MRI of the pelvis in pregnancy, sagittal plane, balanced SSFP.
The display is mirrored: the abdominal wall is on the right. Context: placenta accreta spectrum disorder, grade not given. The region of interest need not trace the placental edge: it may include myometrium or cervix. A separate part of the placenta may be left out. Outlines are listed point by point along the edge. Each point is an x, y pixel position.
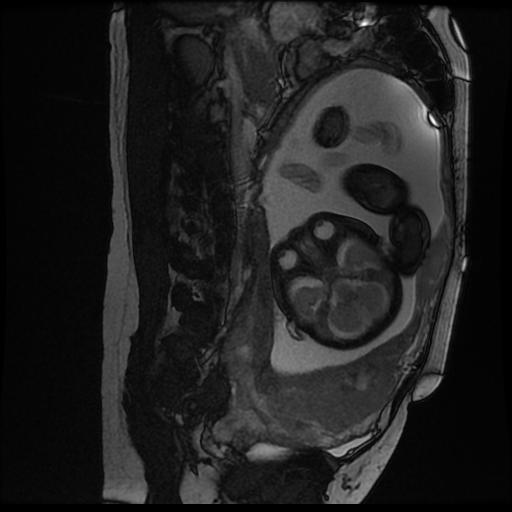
{"region of interest for placenta accreta": "outline 260,209 252,240 252,280 224,337 222,360 230,382 230,402 217,426 225,439 242,448 261,439 313,448 365,433 375,425 396,384 422,350 442,285 449,238 442,227 419,270 414,313 400,336 347,366 303,377 277,375 270,354 267,237"}
The region takes up about 8% of the picture's area.